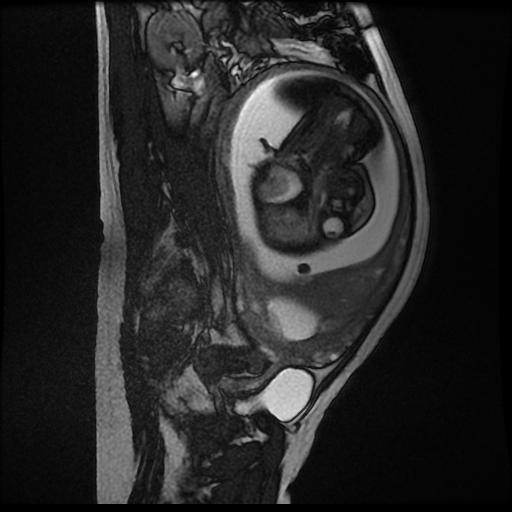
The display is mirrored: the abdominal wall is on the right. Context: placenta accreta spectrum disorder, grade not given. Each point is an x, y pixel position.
Sagittal MRI of a pregnant patient, balanced steady-state free precession.
Position of the paraspinal muscle: (137, 113).
Position of the amniotic fluid: (261, 116) and (385, 178).
Position of the placenta: (365, 305).
Position of the subcutaneous fat: (110, 384) and (108, 440).